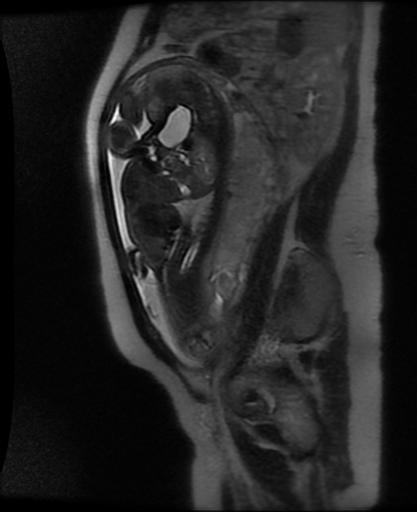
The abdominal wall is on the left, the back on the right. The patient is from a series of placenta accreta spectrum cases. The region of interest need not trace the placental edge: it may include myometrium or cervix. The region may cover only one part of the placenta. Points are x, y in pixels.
Sagittal MRI of a pregnant patient.
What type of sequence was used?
Single-shot turbo spin echo (ssh-TSE).
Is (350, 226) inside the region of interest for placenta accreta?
No, it lies outside the region.
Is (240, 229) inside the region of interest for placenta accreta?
Yes.
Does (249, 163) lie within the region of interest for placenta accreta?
Yes.